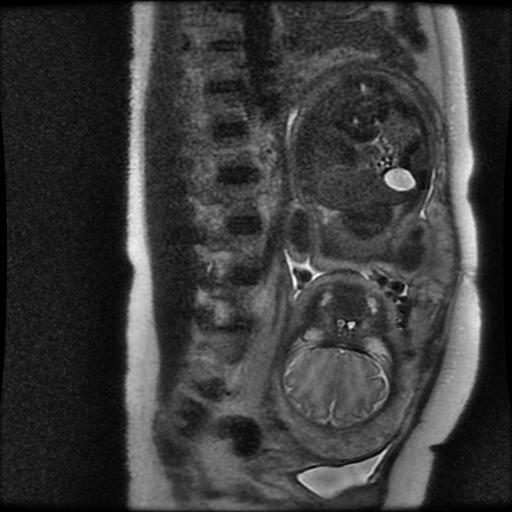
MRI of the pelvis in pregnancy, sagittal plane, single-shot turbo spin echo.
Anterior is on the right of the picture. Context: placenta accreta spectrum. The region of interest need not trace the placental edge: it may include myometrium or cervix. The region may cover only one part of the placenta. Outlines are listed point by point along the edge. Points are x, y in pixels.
The region of interest for placenta accreta spans about 55% of the picture's height. It takes up about 4% of the picture's area.
Position of the region of interest for placenta accreta: outline 435,189 431,211 437,230 437,251 412,297 398,392 385,409 359,430 323,432 307,424 289,408 276,389 271,372 268,390 276,434 306,459 353,460 376,452 392,438 420,386 426,367 440,344 459,255 446,206.